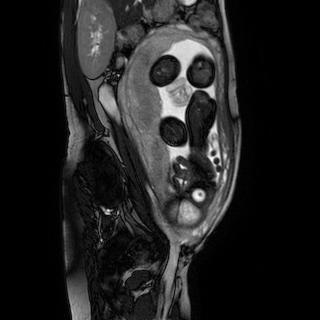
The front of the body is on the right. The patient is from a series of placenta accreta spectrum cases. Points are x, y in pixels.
Sagittal MRI of the gravid uterus, balanced turbo field echo.
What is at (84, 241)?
Gluteal muscle.
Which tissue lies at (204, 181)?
Fetal limb.
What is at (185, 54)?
Amniotic fluid.
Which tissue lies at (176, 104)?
Umbilical cord.
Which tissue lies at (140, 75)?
Placenta.